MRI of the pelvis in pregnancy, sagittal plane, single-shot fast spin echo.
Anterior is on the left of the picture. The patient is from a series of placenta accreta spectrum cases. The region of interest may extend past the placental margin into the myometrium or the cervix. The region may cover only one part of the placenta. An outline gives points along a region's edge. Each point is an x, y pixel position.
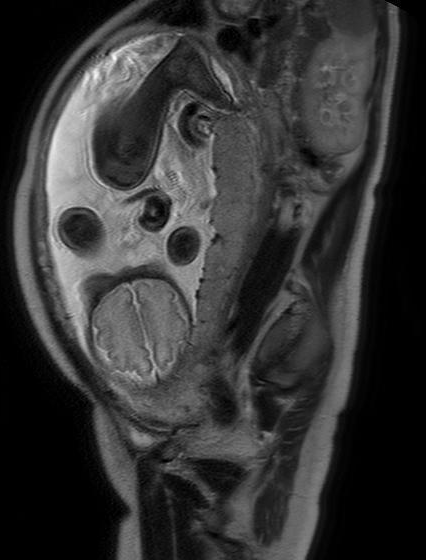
The region of interest for placenta accreta spans about 55% of the picture's height. At its thickest the region measures about 15% of its long extent.
Region of interest for placenta accreta: outline (237, 115) (266, 125) (272, 158) (267, 208) (232, 289) (220, 369) (205, 385) (203, 417) (187, 424) (157, 423) (128, 407) (117, 390) (143, 394) (165, 387) (192, 348) (199, 318) (197, 286) (205, 253) (219, 235) (212, 218) (219, 199) (215, 129) (222, 119).